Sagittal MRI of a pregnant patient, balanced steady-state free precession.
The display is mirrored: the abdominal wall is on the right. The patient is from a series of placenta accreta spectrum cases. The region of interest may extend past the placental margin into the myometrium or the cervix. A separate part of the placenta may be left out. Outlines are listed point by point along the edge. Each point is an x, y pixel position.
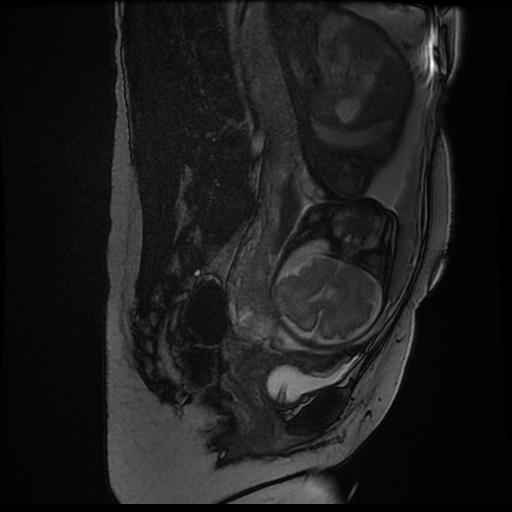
Position of the placental region of interest: outline 257,12 246,13 239,27 250,98 266,136 256,215 236,251 227,291 233,330 225,374 239,392 260,386 266,371 283,363 265,275 300,204 292,181 293,124.
The region is at most about 15% as thick as it is long.